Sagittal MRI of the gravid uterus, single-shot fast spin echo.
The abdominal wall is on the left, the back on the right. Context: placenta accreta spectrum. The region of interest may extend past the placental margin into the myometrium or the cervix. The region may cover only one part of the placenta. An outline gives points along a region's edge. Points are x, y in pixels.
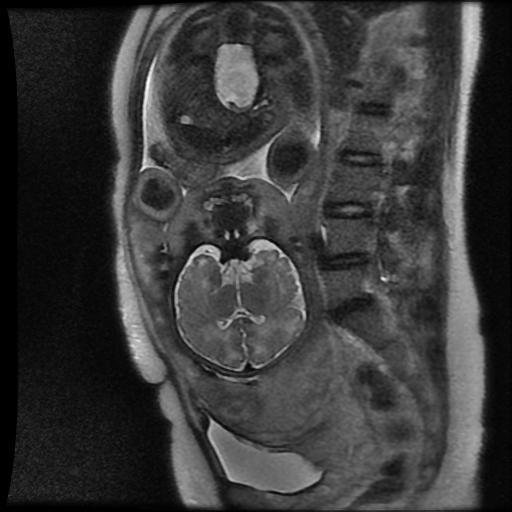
From top to bottom the placental region of interest covers roughly 45% of the picture.
Placental region of interest: outline (129, 205) (162, 233) (169, 306) (178, 335) (213, 376) (241, 384) (258, 381) (291, 355) (312, 319) (316, 259) (329, 327) (340, 350) (339, 390) (320, 424) (300, 441) (283, 446) (254, 441) (232, 431) (201, 407) (158, 334) (127, 225).